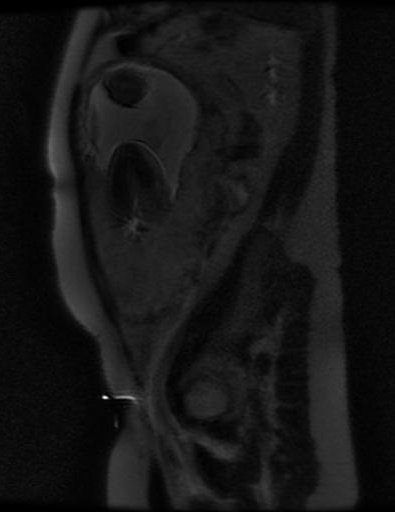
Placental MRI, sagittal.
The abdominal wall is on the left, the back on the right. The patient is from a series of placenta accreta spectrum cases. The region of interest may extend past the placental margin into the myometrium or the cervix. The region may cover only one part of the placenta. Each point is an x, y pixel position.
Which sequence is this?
Single-shot turbo spin echo (ssh-TSE).
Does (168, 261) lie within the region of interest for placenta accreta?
Yes, it lies within the region.
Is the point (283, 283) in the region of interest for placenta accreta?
No, it is outside.
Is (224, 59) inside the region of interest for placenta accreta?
No, it lies outside the region.